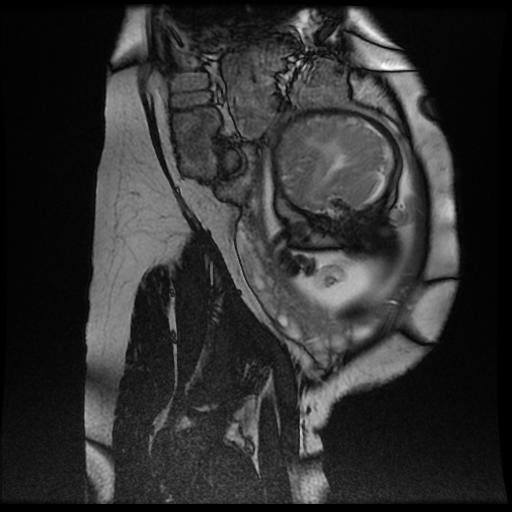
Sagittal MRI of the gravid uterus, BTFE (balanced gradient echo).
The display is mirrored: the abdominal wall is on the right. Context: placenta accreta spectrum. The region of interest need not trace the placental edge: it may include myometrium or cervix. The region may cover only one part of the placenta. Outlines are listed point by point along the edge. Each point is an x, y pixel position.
Position of the placental region of interest: outline 254,181 235,233 245,278 266,312 317,361 351,353 372,331 383,305 362,321 332,317 293,285 265,246.
- The region fills about 3% of the picture.
- It spans about 35% of the picture's height.